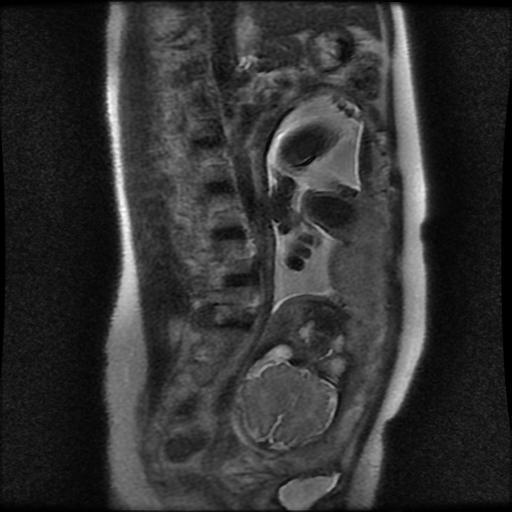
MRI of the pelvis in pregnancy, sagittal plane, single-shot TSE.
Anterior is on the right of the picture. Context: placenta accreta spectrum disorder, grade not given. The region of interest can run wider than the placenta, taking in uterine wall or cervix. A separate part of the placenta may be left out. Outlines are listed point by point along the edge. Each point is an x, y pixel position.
Position of the placental region of interest: outline (375, 142) (354, 231) (335, 258) (349, 304) (351, 359) (333, 435) (302, 454) (256, 458) (240, 453) (222, 428) (208, 446) (204, 464) (228, 480) (243, 485) (309, 473) (338, 462) (351, 441) (373, 388) (386, 335) (389, 175) (386, 155).
- From top to bottom the region covers roughly 65% of the picture.
- It takes up about 5% of the picture's area.